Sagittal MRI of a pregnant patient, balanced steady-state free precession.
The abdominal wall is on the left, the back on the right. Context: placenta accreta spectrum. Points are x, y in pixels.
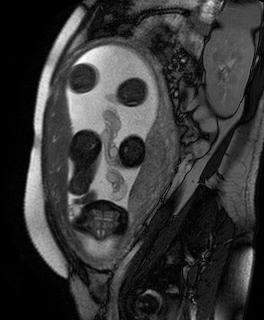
Fetal limb: (84, 76) and (84, 155).
Amniotic fluid: (143, 113) and (95, 248).
Umbilical cord: (110, 115).
Placenta: (142, 198).
Iliopsoas muscle: (166, 217).